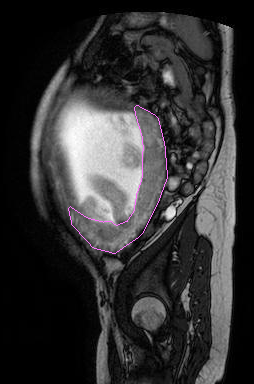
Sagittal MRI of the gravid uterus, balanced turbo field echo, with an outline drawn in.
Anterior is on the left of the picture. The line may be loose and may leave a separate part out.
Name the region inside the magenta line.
The placenta accreta region of interest. It spans about 40% of the picture's height. At its thickest the region measures about 20% of its long extent.